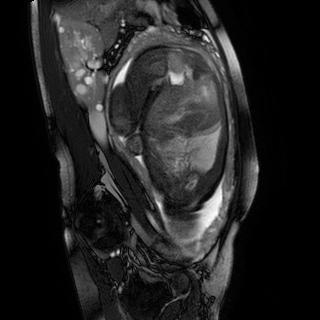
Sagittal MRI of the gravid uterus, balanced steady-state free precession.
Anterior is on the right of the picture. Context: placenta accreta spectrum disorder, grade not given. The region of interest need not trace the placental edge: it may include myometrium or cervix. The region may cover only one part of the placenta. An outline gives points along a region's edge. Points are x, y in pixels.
Measurements: The region of interest for placenta accreta fills about 1% of the picture.
Region of interest for placenta accreta: outline 232,128 227,161 227,174 223,186 222,211 209,231 201,239 193,243 181,244 183,251 197,259 202,258 213,246 224,221 233,182 235,139.